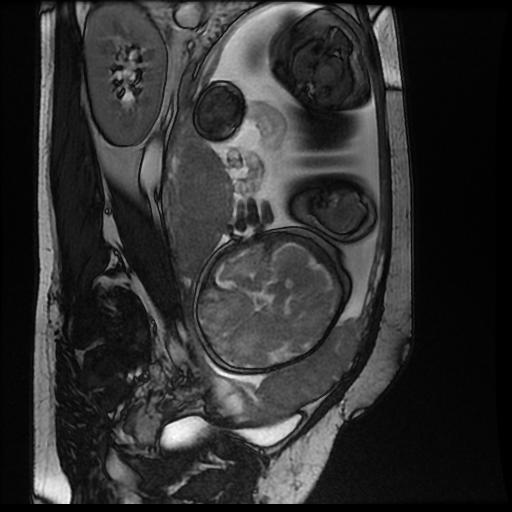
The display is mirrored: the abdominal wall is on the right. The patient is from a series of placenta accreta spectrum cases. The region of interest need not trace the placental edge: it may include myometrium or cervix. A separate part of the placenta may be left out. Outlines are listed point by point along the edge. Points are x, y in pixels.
Sagittal MRI of a pregnant patient, BTFE (balanced gradient echo).
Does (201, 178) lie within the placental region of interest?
Yes, it lies within the region.
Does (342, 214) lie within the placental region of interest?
No, it lies outside the region.
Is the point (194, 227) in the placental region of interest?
Yes, it lies within the region.
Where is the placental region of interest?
Placental region of interest: outline (182, 102) (169, 144) (168, 235) (179, 309) (200, 365) (204, 395) (221, 423) (247, 426) (282, 419) (344, 379) (356, 359) (355, 318) (293, 368) (266, 378) (253, 390) (208, 368) (189, 308) (231, 196) (227, 172).